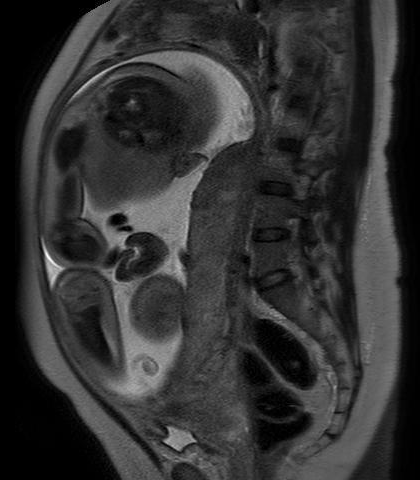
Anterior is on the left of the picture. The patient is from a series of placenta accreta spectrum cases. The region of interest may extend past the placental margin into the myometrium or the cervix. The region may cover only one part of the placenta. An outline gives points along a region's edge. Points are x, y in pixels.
Sagittal MRI of a pregnant patient, single-shot turbo spin echo (ssh-TSE).
{"placenta accreta region of interest": "outline (245, 143) (263, 146) (242, 237) (237, 297) (235, 351) (247, 431) (240, 442) (213, 441) (165, 422) (152, 410) (181, 357) (187, 326) (190, 208) (212, 160)"}
The region spans about 60% of the picture's height.